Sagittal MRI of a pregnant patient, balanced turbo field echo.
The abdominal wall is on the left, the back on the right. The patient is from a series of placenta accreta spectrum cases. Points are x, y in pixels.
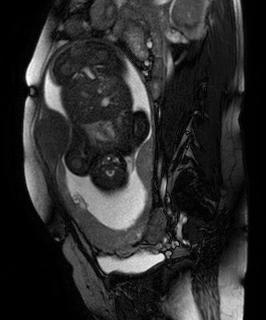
Position of the maternal bowel: (138, 19).
Position of the paraspinal muscle: (221, 37).
Position of the iliopsoas muscle: (197, 68), (192, 103) and (170, 128).
Position of the placenta: (99, 239).
Position of the gluteal muscle: (205, 261).